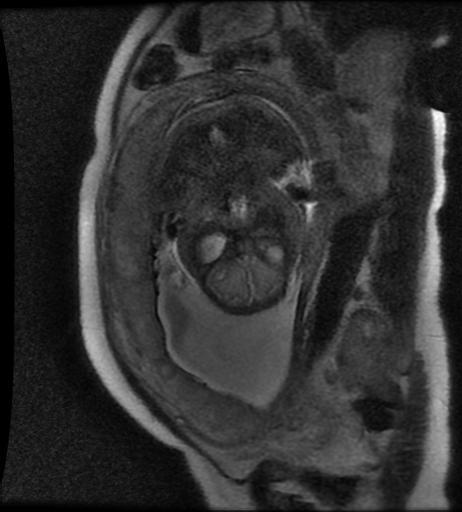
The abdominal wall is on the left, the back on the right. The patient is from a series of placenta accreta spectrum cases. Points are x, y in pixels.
MRI of the pelvis in pregnancy, sagittal plane, single-shot turbo spin echo.
{"fetal trunk": "(241, 125)", "iliopsoas muscle": "(349, 238) and (325, 318)", "paraspinal muscle": "(394, 265)", "amniotic fluid": "(255, 343)", "gluteal muscle": "(399, 472)"}